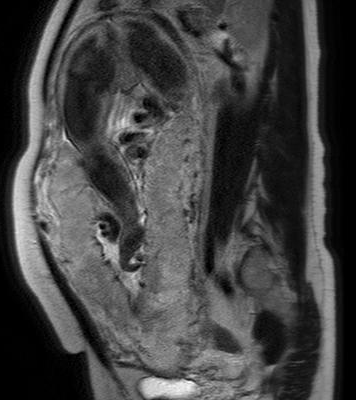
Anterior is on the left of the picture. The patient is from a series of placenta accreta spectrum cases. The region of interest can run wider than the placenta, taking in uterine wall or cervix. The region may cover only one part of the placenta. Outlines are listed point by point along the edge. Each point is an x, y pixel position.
Placental MRI, sagittal, single-shot turbo spin echo (ssh-TSE).
Position of the region of interest for placenta accreta: outline 181,114 203,114 195,241 203,331 185,363 166,376 108,355 74,283 49,246 37,214 33,178 42,151 63,141 90,191 92,240 128,309 135,308 142,300 147,253 146,162 155,135.
The region takes up about 16% of the picture's area.